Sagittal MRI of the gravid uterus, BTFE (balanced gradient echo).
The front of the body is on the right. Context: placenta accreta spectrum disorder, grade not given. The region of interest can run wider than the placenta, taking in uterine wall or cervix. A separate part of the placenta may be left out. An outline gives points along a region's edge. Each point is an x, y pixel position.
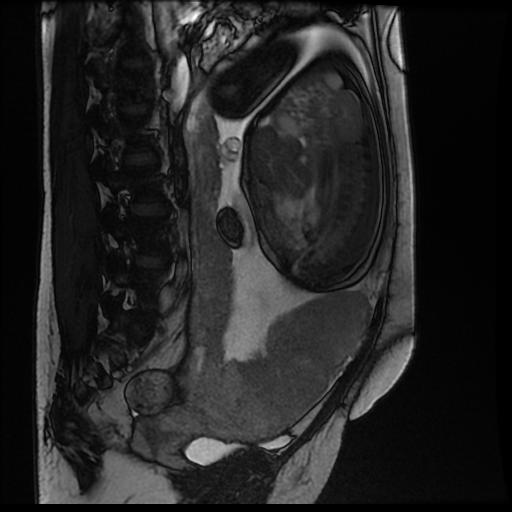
Placental region of interest: outline 203,94 186,123 195,275 185,379 170,409 142,420 154,449 171,449 192,436 239,444 280,436 332,386 370,310 363,291 327,294 274,323 259,362 226,362 231,261 213,221 221,146.
The region spans about 70% of the picture's height.